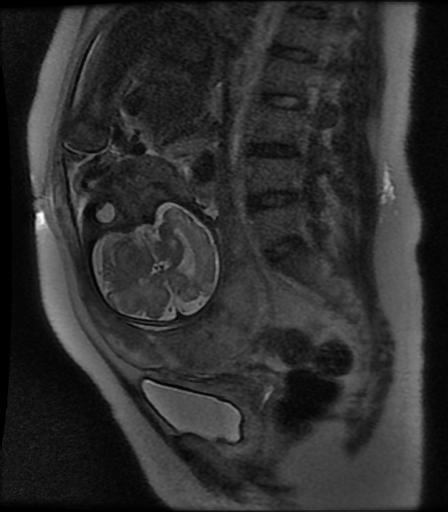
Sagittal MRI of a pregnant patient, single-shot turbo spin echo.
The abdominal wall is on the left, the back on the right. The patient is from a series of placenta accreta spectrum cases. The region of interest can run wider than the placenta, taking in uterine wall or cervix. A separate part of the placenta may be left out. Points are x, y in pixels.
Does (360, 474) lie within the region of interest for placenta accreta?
No.
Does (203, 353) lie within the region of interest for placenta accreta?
Yes.